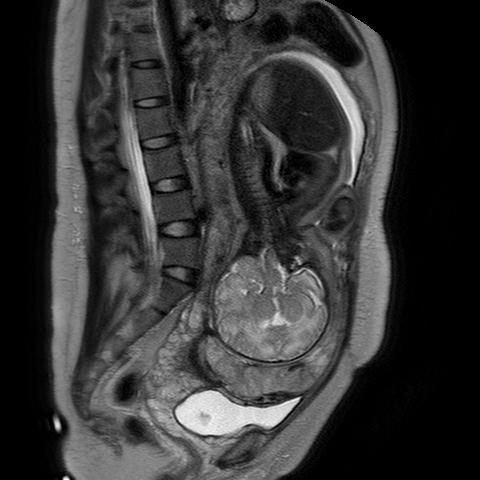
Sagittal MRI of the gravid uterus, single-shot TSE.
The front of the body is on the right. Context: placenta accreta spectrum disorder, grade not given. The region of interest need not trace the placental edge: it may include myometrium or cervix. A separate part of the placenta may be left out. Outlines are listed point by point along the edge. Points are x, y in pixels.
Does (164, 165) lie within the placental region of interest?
No.
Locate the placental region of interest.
Placental region of interest: outline 233,70 209,92 200,131 208,209 205,255 196,293 179,319 171,360 178,382 187,390 218,387 249,402 272,402 309,389 338,346 343,316 341,283 340,276 340,294 331,324 318,348 291,364 247,367 221,351 209,335 207,291 222,261 231,225 223,177 223,130.